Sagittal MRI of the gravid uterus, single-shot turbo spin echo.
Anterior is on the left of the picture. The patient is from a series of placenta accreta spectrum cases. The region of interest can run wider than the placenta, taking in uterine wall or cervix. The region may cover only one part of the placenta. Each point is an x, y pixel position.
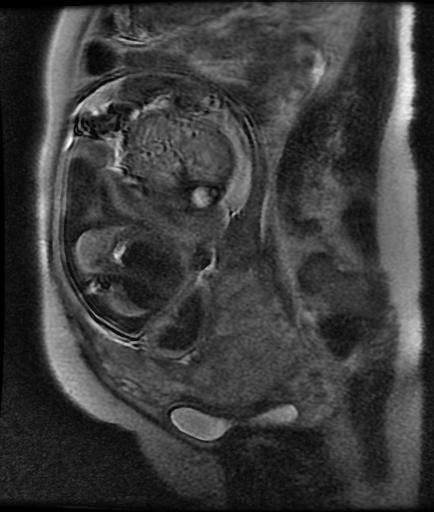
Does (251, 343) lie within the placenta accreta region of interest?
Yes, it lies within the region.
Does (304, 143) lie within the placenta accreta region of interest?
No.
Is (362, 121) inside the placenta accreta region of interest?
No, it is outside.